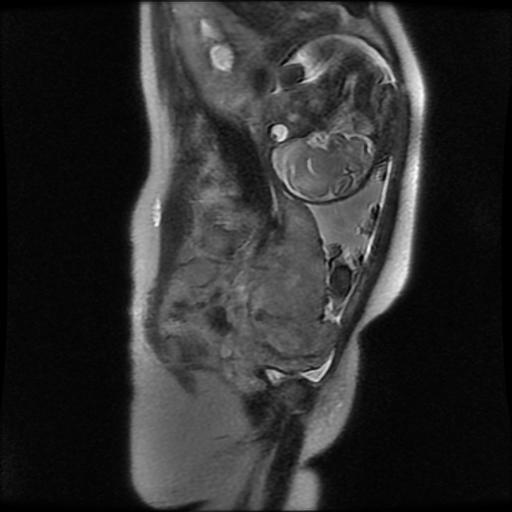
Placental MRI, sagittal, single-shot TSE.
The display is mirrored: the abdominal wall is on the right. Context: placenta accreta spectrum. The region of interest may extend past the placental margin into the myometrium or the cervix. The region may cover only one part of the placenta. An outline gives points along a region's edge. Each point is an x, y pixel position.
- From top to bottom the placenta accreta region of interest covers roughly 35% of the picture.
- It is at most about 50% as thick as it is long.
Placenta accreta region of interest: outline 278,195 278,216 234,286 230,327 266,366 304,372 329,353 337,326 318,317 325,302 323,251 311,215.